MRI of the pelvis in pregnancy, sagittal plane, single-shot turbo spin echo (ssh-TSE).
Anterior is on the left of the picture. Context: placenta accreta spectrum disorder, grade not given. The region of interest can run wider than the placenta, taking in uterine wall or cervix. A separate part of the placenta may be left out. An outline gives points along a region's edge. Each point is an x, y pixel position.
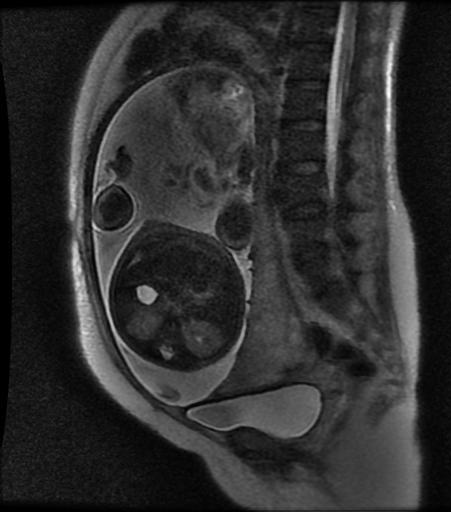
- The region of interest for placenta accreta takes up about 4% of the picture's area.
- It spans about 60% of the picture's height.
Position of the region of interest for placenta accreta: outline 255,81 261,81 268,99 270,224 285,282 312,352 312,371 294,381 209,397 231,374 243,344 252,297 261,167.